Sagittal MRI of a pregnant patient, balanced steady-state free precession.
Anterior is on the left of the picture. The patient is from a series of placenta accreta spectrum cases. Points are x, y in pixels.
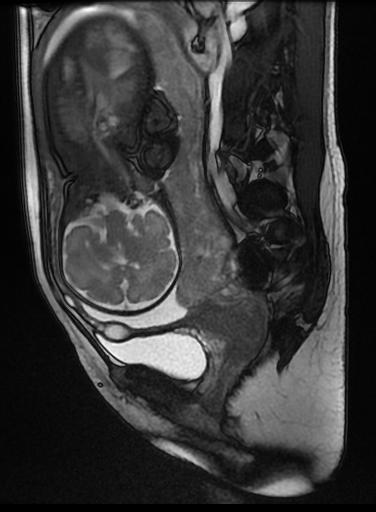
{"fetal trunk": "(99, 46) and (117, 92)", "fetal brain": "(86, 252)", "cervix": "(211, 316)"}